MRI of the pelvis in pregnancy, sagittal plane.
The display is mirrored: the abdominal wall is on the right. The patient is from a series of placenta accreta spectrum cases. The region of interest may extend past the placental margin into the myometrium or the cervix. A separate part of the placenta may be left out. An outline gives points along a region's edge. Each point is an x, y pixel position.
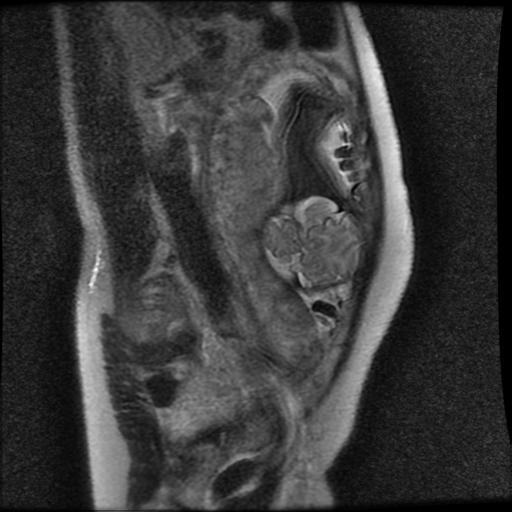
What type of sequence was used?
Single-shot turbo spin echo.
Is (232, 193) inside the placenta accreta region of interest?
Yes, it lies within the region.
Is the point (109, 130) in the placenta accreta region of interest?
No, it is outside.
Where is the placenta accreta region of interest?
Placenta accreta region of interest: outline (255, 95) (226, 98) (213, 127) (205, 167) (212, 232) (228, 287) (275, 375) (324, 395) (337, 346) (315, 333) (308, 307) (260, 257) (256, 224) (272, 203) (273, 168) (259, 123) (269, 109).